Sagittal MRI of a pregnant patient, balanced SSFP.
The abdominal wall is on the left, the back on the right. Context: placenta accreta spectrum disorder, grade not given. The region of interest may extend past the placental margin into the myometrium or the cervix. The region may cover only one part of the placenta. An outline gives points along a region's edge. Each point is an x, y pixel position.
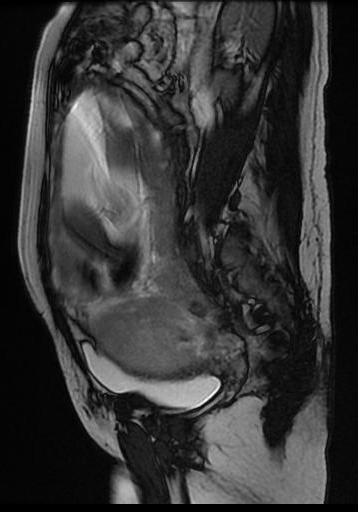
Position of the region of interest for placenta accreta: outline (135, 101) (169, 143) (177, 166) (176, 239) (184, 265) (247, 351) (243, 366) (221, 378) (207, 370) (184, 383) (129, 378) (98, 355) (52, 283) (49, 216) (56, 196) (64, 245) (98, 293) (136, 295) (153, 278) (132, 134).
The region fills about 11% of the picture.